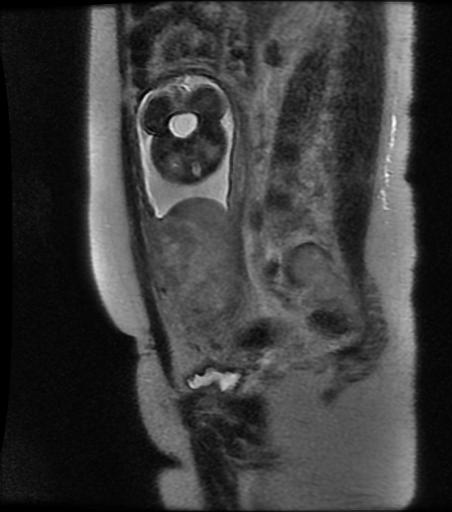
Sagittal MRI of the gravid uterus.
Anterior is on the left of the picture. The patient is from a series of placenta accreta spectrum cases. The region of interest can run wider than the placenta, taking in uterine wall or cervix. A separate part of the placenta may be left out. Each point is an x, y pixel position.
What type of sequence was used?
Single-shot turbo spin echo (ssh-TSE).
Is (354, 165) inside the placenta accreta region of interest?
No, it lies outside the region.
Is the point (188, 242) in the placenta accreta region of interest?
Yes.
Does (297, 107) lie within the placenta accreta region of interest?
No, it lies outside the region.